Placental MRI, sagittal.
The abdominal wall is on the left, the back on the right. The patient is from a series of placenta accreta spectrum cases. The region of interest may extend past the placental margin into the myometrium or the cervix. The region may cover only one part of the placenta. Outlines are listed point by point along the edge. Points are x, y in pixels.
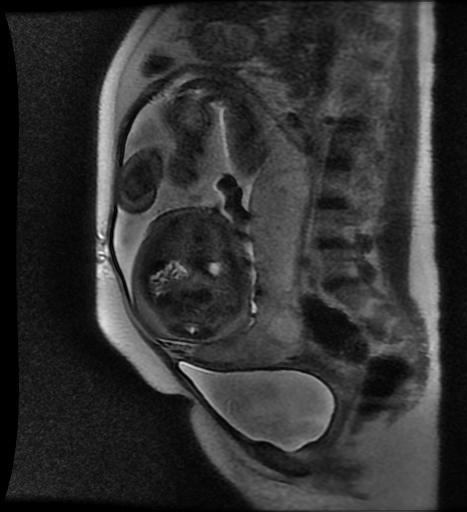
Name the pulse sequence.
Single-shot fast spin echo.
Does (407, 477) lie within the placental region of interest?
No, it is outside.
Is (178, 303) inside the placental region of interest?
No, it is outside.
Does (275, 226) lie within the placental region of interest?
Yes, it is inside.
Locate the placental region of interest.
Placental region of interest: outline (268, 113) (304, 155) (310, 179) (300, 251) (306, 332) (318, 349) (358, 367) (363, 375) (355, 389) (328, 386) (301, 370) (225, 371) (187, 356) (195, 348) (241, 337) (253, 325) (256, 263) (250, 200) (268, 159) (272, 138).